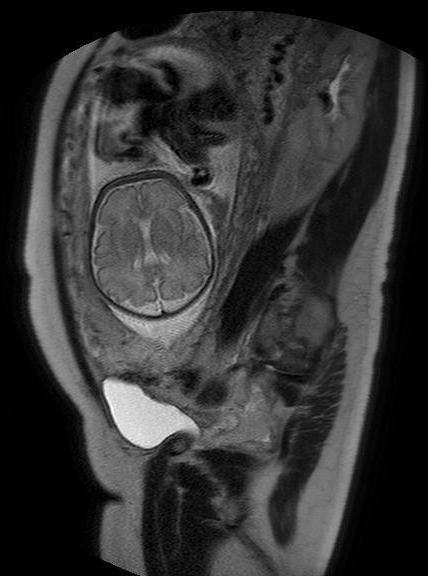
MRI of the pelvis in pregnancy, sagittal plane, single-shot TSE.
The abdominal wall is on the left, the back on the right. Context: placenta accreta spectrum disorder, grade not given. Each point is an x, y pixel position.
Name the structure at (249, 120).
Maternal bowel.
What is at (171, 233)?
Fetal brain.
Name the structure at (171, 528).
Hip or thigh muscle.
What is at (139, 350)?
Placenta.
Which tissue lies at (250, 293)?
Iliopsoas muscle.